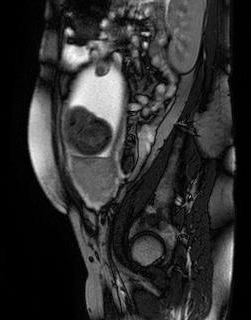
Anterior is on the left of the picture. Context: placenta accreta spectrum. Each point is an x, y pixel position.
Sagittal MRI of a pregnant patient, BTFE (balanced gradient echo).
Position of the maternal bowel: (73, 55).
Position of the maternal kidney: (181, 55).
Position of the paraspinal muscle: (201, 94).
Position of the iliopsoas muscle: (159, 134).
Position of the placenta: (85, 163).
Position of the gluteal muscle: (182, 182).
Position of the myometrium: (96, 204).